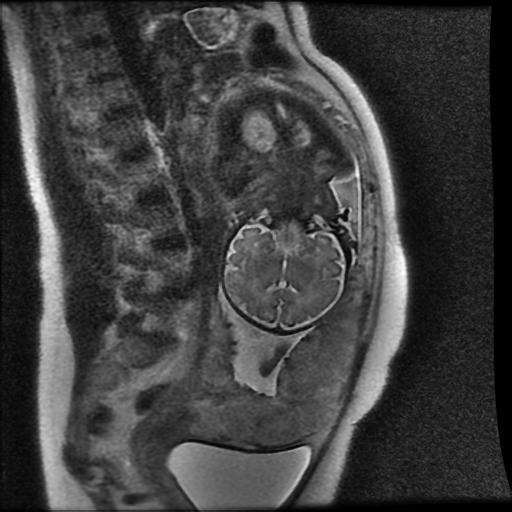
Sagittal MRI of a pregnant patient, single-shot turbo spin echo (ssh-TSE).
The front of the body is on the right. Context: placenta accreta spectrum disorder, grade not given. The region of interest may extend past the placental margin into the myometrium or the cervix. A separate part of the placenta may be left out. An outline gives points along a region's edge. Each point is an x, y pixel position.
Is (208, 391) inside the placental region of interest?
Yes.
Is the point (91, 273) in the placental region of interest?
No, it is outside.
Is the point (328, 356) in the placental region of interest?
Yes.
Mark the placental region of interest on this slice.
Placental region of interest: outline 366,254 347,294 282,367 275,396 237,384 216,303 206,303 202,343 137,426 139,445 168,448 205,440 239,450 279,450 330,423 344,400 368,316.